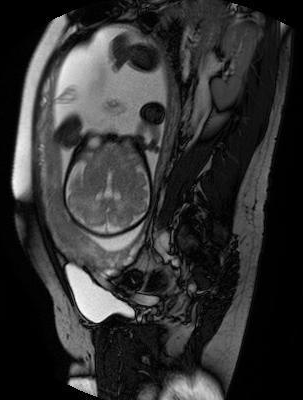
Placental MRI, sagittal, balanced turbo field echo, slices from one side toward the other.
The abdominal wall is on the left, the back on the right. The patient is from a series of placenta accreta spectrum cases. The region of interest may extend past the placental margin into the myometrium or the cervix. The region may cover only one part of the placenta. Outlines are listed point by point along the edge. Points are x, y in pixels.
Image 1: placenta accreta region of interest, outline (49, 70) (52, 71) (50, 132) (59, 157) (60, 196) (71, 224) (106, 252) (125, 250) (146, 225) (137, 253) (116, 278) (95, 275) (69, 258) (52, 240) (42, 201) (36, 146) (41, 83).
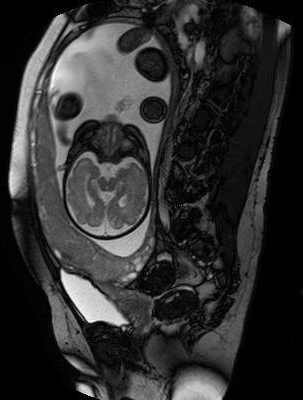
Image 2: region of interest, outline (42, 90) (45, 90) (57, 191) (72, 228) (106, 252) (127, 259) (137, 253) (145, 243) (154, 220) (154, 246) (140, 273) (131, 283) (107, 283) (72, 268) (54, 253) (45, 239) (39, 218) (28, 138) (33, 100).
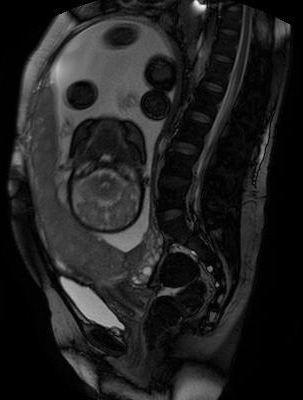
Image 3: region of interest, outline (44, 72) (54, 99) (55, 188) (66, 211) (83, 231) (126, 255) (139, 248) (154, 226) (163, 234) (162, 252) (148, 285) (152, 295) (135, 316) (120, 313) (87, 282) (57, 271) (40, 238) (26, 150) (31, 97).
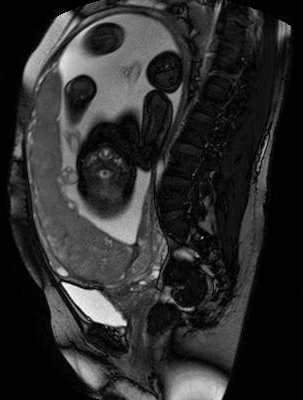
Image 4: region of interest, outline (51, 60) (58, 78) (56, 189) (86, 222) (132, 244) (153, 186) (168, 254) (152, 286) (124, 290) (70, 283) (47, 260) (33, 221) (25, 126) (31, 96).
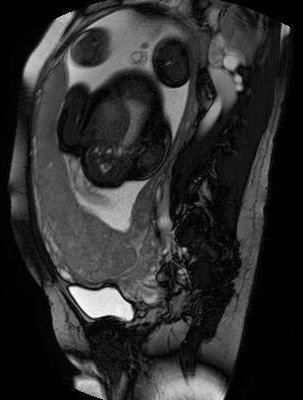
Image 5: region of interest, outline (59, 54) (66, 84) (57, 143) (75, 199) (108, 226) (129, 233) (133, 205) (154, 179) (160, 248) (138, 301) (124, 296) (112, 282) (96, 288) (66, 282) (48, 256) (32, 188) (30, 138) (37, 85).
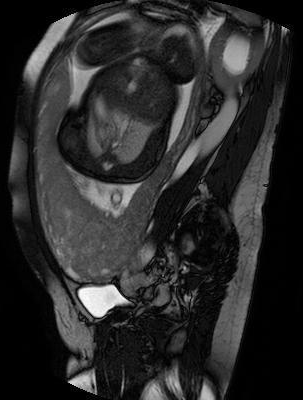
Image 6: region of interest, outline (63, 51) (68, 95) (55, 141) (64, 170) (89, 206) (121, 216) (174, 144) (172, 172) (156, 194) (141, 240) (125, 266) (102, 283) (76, 283) (62, 269) (48, 248) (38, 209) (34, 118) (48, 65).
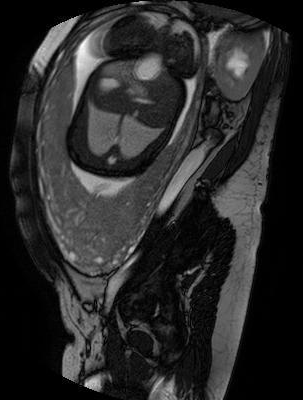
Image 7: region of interest, outline (62, 54) (70, 56) (73, 74) (67, 163) (89, 194) (116, 196) (187, 136) (185, 152) (134, 251) (116, 269) (101, 274) (73, 269) (58, 251) (39, 203) (34, 167) (38, 98) (48, 71).
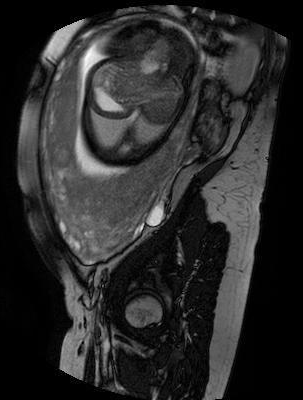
Image 8: region of interest, outline (74, 45) (75, 120) (71, 154) (78, 174) (110, 181) (158, 155) (173, 133) (186, 128) (175, 164) (150, 208) (142, 231) (129, 246) (113, 256) (85, 265) (60, 237) (48, 205) (38, 158) (46, 93) (64, 55).
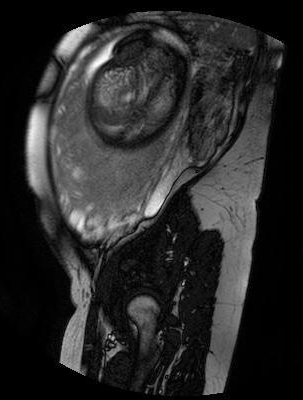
Image 9: region of interest, outline (72, 68) (81, 72) (84, 126) (90, 140) (107, 153) (136, 151) (158, 141) (185, 107) (167, 165) (146, 200) (141, 221) (118, 240) (89, 242) (70, 225) (53, 195) (49, 124) (62, 77).